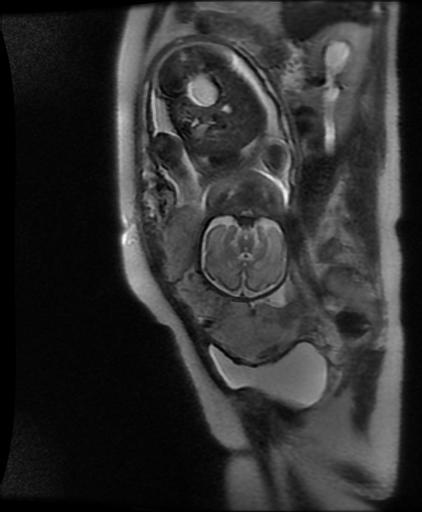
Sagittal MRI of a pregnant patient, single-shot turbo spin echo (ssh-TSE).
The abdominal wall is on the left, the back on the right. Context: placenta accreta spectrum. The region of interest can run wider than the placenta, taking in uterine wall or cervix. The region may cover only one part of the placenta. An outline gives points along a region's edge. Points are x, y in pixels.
{"region of interest for placenta accreta": "outline (149, 163) (171, 190) (175, 208) (198, 211) (197, 268) (216, 294) (244, 305) (282, 308) (292, 296) (290, 266) (295, 260) (336, 327) (339, 346) (319, 352) (311, 343) (301, 341) (273, 361) (255, 365) (234, 363) (225, 355) (184, 311) (153, 256) (143, 201) (143, 179)"}
The region takes up about 6% of the picture's area.